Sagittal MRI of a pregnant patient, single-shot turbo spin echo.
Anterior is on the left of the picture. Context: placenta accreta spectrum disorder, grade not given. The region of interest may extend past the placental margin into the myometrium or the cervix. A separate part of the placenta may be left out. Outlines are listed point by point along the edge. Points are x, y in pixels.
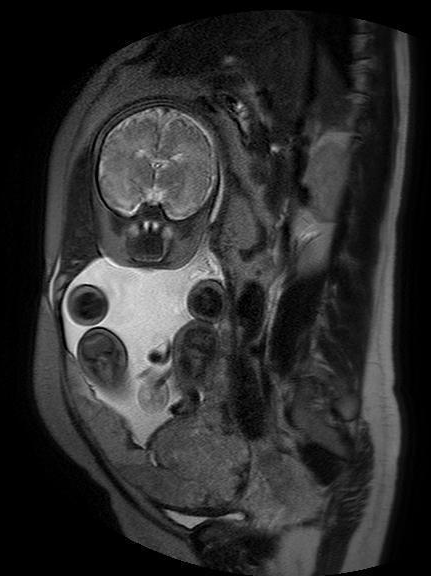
{"placental region of interest": "outline 235,328 228,393 250,453 244,494 222,509 193,511 166,504 123,478 104,458 68,388 65,350 78,361 98,403 119,416 136,445 150,449 163,425 201,411 205,389 219,363 221,342"}
The region fills about 6% of the picture. It spans about 30% of the picture's height.